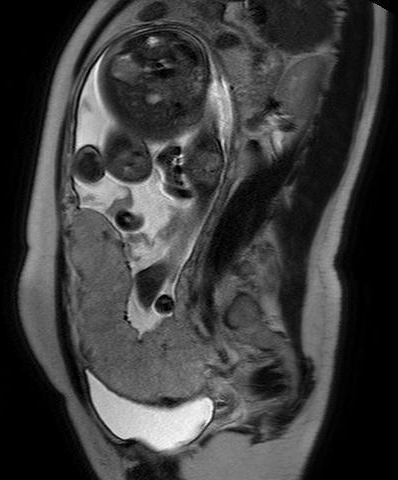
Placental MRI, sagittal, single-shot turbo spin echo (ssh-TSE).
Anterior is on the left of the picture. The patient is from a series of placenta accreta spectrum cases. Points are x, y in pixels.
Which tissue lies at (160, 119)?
Fetal trunk.
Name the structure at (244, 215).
Iliopsoas muscle.
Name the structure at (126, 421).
Maternal bladder.
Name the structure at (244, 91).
Maternal bowel.
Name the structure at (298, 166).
Paraspinal muscle.